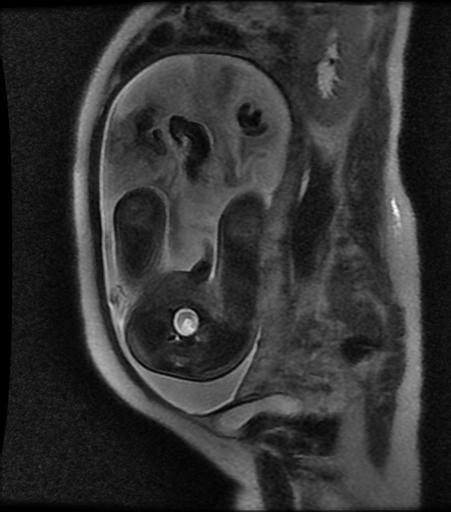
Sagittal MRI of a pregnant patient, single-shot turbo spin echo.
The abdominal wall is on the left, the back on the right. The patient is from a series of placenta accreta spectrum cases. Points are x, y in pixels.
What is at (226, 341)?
Fetal trunk.
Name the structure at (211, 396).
Amniotic fluid.
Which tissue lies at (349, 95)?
Maternal kidney.
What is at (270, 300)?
Myometrium.
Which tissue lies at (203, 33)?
Maternal bowel.